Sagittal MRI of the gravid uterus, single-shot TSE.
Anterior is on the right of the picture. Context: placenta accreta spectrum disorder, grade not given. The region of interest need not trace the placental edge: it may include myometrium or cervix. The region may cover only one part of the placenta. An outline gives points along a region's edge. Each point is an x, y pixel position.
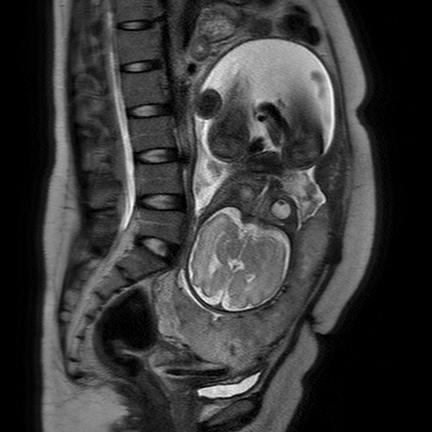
Measurements: The placental region of interest takes up about 6% of the picture's area. It spans about 40% of the picture's height.
Position of the placental region of interest: outline (329, 205) (304, 224) (297, 268) (268, 308) (246, 316) (209, 315) (187, 297) (178, 267) (153, 283) (160, 335) (166, 342) (155, 350) (161, 375) (177, 382) (222, 380) (254, 366) (277, 346) (325, 261) (334, 231).